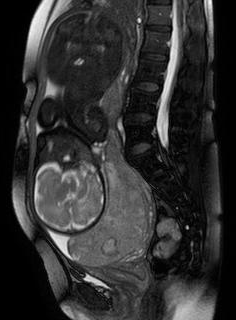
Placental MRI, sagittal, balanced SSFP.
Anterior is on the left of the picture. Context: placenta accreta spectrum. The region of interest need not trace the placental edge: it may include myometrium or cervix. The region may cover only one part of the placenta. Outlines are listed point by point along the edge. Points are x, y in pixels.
{"placental region of interest": "outline 117,81 122,87 122,105 115,127 122,157 148,184 154,201 154,232 146,254 148,287 139,291 88,271 69,252 69,240 90,232 103,219 109,204 105,151 110,119 102,95"}
At its thickest the region measures about 30% of its long extent.